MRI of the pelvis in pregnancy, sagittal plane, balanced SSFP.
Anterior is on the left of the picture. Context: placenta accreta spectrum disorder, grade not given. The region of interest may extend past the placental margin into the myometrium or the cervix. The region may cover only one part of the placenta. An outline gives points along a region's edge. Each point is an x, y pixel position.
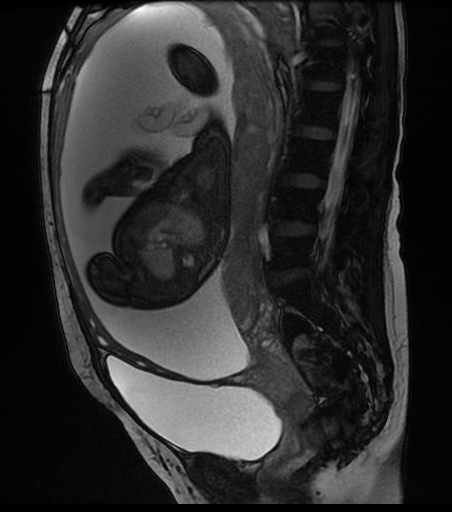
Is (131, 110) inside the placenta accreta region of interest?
No, it is outside.
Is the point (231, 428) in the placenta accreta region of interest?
No.
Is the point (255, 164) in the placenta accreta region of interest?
Yes, it lies within the region.
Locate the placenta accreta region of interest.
Placenta accreta region of interest: outline (230, 4) (253, 12) (259, 20) (265, 51) (285, 101) (266, 216) (257, 241) (268, 292) (280, 306) (281, 340) (315, 395) (312, 405) (296, 414) (285, 411) (264, 389) (235, 383) (253, 362) (236, 321) (226, 276) (235, 235) (232, 177) (240, 114) (233, 96) (235, 59) (215, 7).